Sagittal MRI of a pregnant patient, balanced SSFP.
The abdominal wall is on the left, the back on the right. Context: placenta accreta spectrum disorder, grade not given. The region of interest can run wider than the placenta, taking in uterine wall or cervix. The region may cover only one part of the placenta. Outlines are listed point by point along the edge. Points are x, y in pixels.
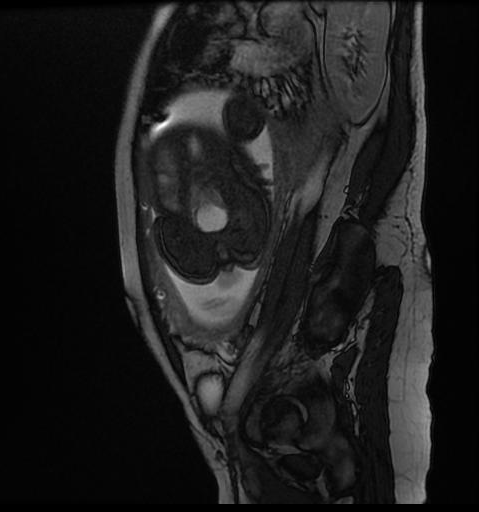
The region of interest for placenta accreta is at most about 10% as thick as it is long.
Region of interest for placenta accreta: outline (143, 155) (150, 231) (166, 274) (183, 308) (205, 327) (210, 327) (227, 323) (242, 312) (249, 303) (239, 324) (223, 338) (186, 334) (161, 304) (149, 257) (140, 206) (137, 158).